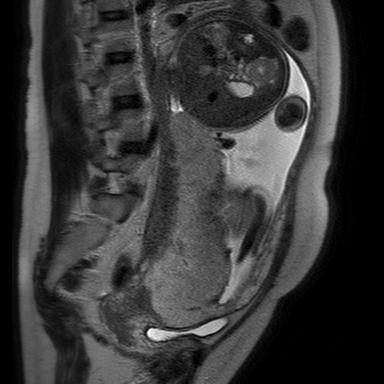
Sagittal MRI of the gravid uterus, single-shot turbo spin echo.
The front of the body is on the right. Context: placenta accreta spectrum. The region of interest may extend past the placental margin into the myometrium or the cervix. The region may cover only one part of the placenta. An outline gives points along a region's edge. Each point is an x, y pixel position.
- At its thickest the region of interest for placenta accreta measures about 40% of its long extent.
- It spans about 60% of the picture's height.
Region of interest for placenta accreta: outline 178,110 160,111 156,189 142,261 130,282 103,300 105,324 122,334 147,325 189,326 224,314 233,301 217,301 227,285 230,254 202,215 217,147 204,126.